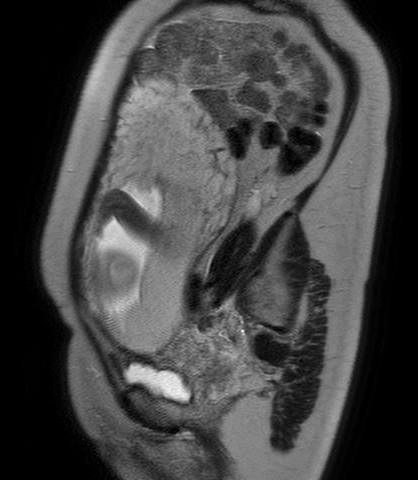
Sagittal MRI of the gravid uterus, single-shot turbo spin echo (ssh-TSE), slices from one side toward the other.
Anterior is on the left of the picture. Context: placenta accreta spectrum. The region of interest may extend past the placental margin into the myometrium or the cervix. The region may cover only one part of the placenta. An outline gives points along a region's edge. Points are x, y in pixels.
Image 1: placental region of interest, outline 176,89 191,92 213,117 239,165 238,176 229,220 186,279 182,329 156,351 136,353 105,328 140,301 151,253 171,246 163,222 167,197 160,185 135,173 153,123.
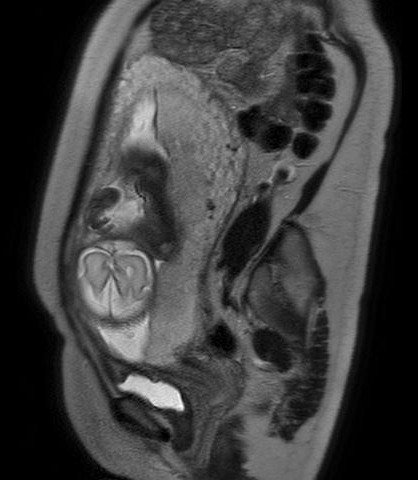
Image 2: region of interest, outline 170,61 215,93 249,155 206,277 214,325 202,342 209,354 240,368 234,404 220,409 143,361 158,270 182,251 185,239 175,207 174,159 157,134 158,78.
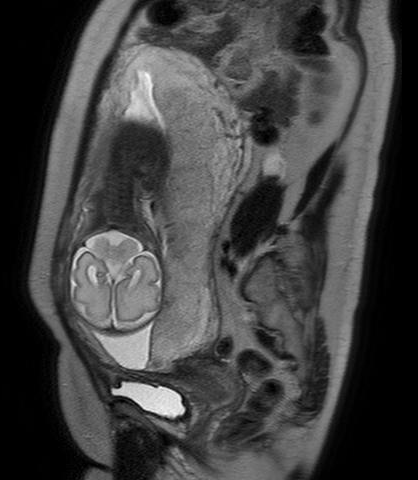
Image 3: region of interest, outline 150,43 185,50 207,64 227,88 252,143 245,177 211,250 220,329 209,353 243,378 245,396 236,408 217,410 178,385 146,377 164,293 173,150 144,64.
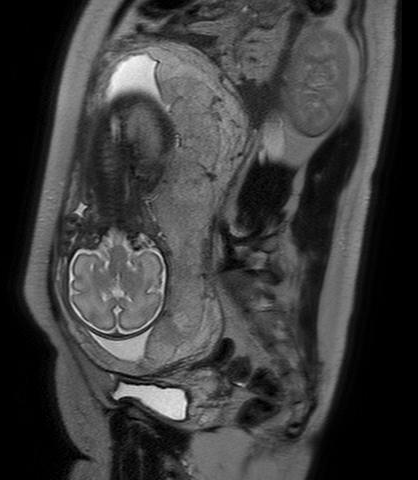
Image 4: region of interest, outline 173,40 211,60 232,84 249,111 251,139 213,225 211,271 223,327 213,351 172,374 129,376 139,370 164,314 174,270 155,207 183,150 157,78 155,44.
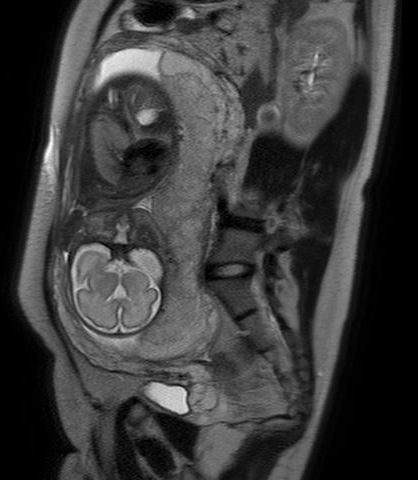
Image 5: region of interest, outline 186,42 208,52 223,69 236,87 242,110 241,143 231,161 220,165 211,178 213,199 198,260 198,283 211,298 217,327 205,353 188,365 164,372 129,372 125,371 137,347 159,316 175,267 171,241 154,198 178,173 183,141 175,105 164,83 164,54 173,45.
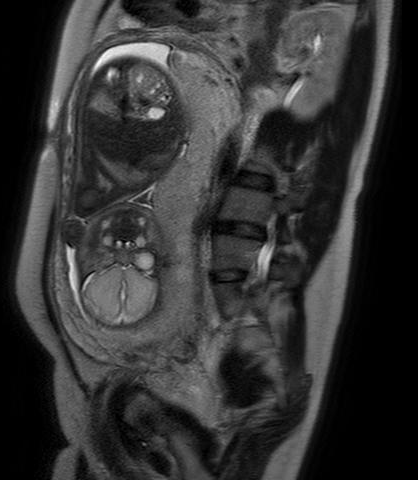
Image 6: region of interest, outline 181,37 203,49 237,78 244,100 240,118 216,155 205,208 192,229 201,287 197,332 188,333 179,343 141,350 121,341 162,314 167,296 164,276 172,260 161,228 156,193 169,170 190,149 191,109 173,58.
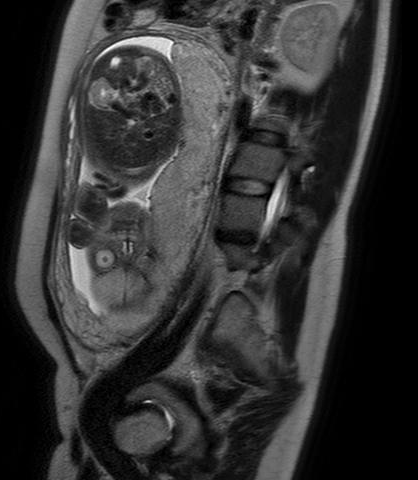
Image 7: region of interest, outline 179,31 203,40 222,58 234,86 215,185 185,275 163,313 143,332 126,336 104,323 134,313 153,291 160,238 152,193 182,148 186,123 186,91 173,53.
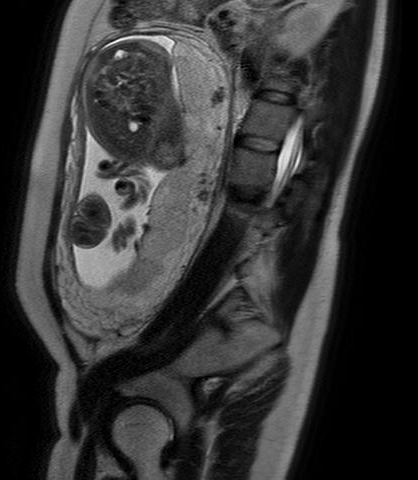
Image 8: region of interest, outline 178,28 216,51 230,84 228,128 206,227 173,293 137,334 95,338 84,330 97,301 134,265 156,185 189,161 187,106 174,54.
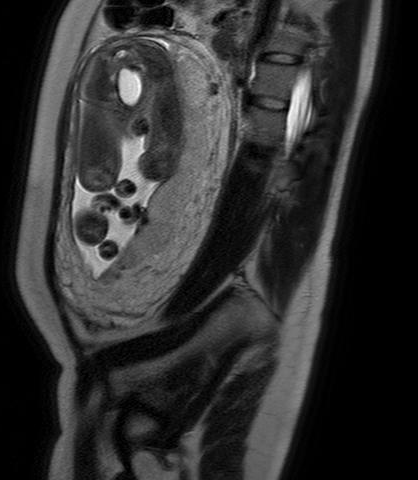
Image 9: region of interest, outline 180,31 204,42 220,66 231,119 227,170 190,266 162,310 140,326 102,326 72,311 146,222 153,194 186,151.
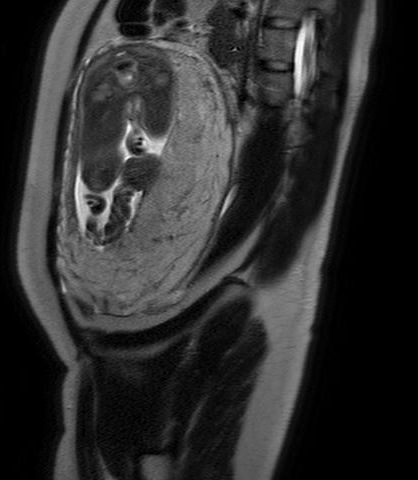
Image 10: region of interest, outline 186,45 201,51 216,72 228,106 233,158 224,200 179,302 136,315 93,310 71,290 123,242 162,173 180,98 176,47.
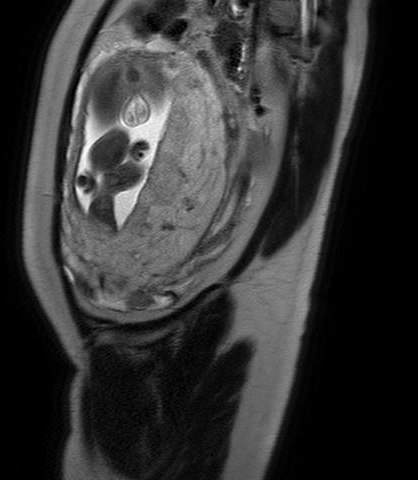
Image 11: region of interest, outline 195,51 212,76 223,115 226,174 218,208 189,255 161,280 139,292 122,289 93,271 96,251 122,231 155,168 181,68.
The region is largest on image 3.